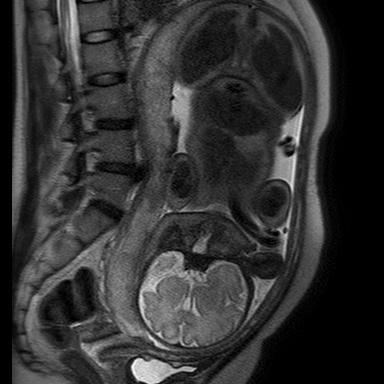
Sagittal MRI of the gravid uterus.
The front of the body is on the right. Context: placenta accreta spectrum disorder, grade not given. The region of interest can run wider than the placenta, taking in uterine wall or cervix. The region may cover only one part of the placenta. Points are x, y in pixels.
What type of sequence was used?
Single-shot turbo spin echo.
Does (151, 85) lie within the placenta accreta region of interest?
Yes.
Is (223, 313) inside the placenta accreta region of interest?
No.
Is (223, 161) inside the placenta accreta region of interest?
No.